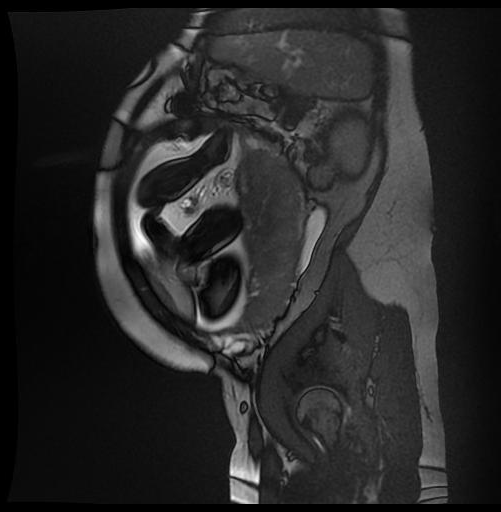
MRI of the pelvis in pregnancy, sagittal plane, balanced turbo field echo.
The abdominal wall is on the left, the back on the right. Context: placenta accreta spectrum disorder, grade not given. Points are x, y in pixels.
Position of the maternal liver: (267, 63) and (334, 67).
Position of the subcutaneous fat: (392, 232).
Position of the fetal limb: (224, 270).
Position of the iliopsoas muscle: (275, 395).
Position of the gluteal muscle: (377, 397).